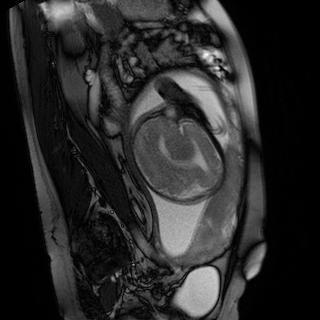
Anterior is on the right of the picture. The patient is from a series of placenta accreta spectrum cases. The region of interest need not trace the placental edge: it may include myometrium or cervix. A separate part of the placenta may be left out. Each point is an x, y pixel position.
Sagittal MRI of the gravid uterus, BTFE (balanced gradient echo).
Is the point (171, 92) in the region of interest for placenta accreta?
No, it is outside.
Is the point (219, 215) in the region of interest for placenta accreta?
Yes, it is inside.